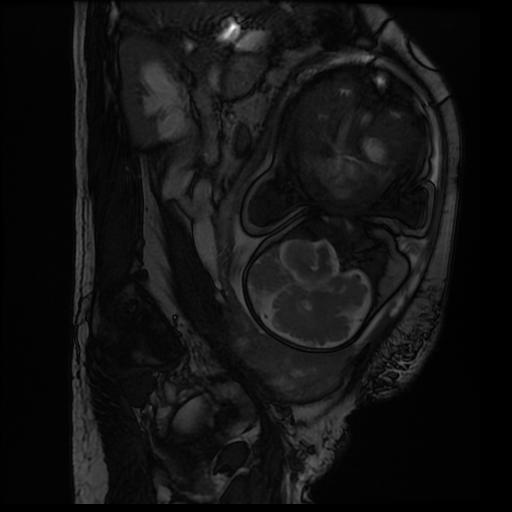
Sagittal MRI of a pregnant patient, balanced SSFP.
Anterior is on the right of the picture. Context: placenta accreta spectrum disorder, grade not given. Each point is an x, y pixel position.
Maternal kidney: (173, 123).
Paraspinal muscle: (111, 151) and (117, 237).
Fetal trunk: (349, 166).
Placenta: (284, 368).
Gluteal muscle: (117, 425).
Subcutaneous fat: (95, 477).